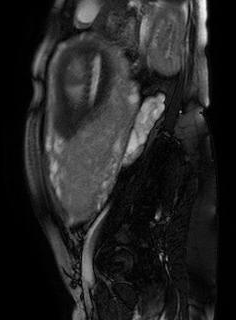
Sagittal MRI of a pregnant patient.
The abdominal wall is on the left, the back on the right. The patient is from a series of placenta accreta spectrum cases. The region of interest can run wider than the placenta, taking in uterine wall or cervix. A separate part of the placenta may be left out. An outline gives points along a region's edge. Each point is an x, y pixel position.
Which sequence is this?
Balanced turbo field echo.
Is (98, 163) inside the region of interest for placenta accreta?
Yes.
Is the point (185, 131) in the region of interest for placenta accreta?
No, it is outside.
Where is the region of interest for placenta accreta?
Region of interest for placenta accreta: outline 119,53 140,102 122,167 106,202 86,225 71,229 54,207 46,184 45,131 48,124 59,138 67,140 104,110 113,95 115,55.